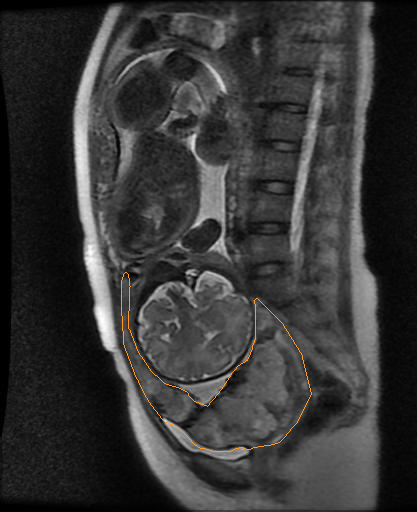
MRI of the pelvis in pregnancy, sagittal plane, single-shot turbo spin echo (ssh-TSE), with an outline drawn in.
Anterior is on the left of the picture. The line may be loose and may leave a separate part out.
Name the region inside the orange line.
The placental region of interest. It spans about 35% of the picture's height.